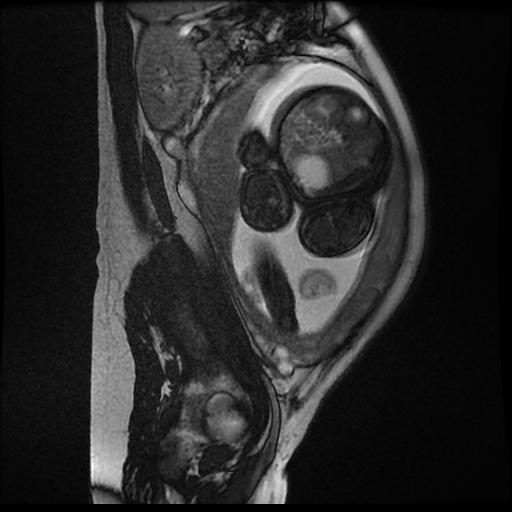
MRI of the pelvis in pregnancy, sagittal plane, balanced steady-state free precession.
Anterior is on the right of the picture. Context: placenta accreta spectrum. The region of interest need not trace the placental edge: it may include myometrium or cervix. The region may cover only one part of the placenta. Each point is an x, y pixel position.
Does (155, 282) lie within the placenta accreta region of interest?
No, it lies outside the region.
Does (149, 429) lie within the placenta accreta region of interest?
No.
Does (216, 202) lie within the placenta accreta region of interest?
Yes, it is inside.